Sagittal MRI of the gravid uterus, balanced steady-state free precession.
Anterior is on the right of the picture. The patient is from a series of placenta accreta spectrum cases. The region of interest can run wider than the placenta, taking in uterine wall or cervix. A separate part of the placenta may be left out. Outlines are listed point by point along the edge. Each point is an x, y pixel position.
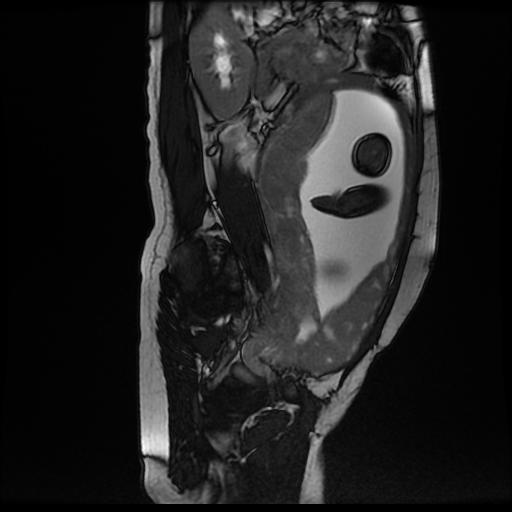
- The placental region of interest takes up about 7% of the picture's area.
- From top to bottom the region covers roughly 60% of the picture.
Placental region of interest: outline 313,83 289,94 258,175 281,298 271,316 244,341 243,357 254,374 268,378 276,373 267,362 318,376 343,367 371,332 397,262 397,243 358,285 350,301 320,325 312,299 314,258 294,189 305,176 305,154 329,114 331,93.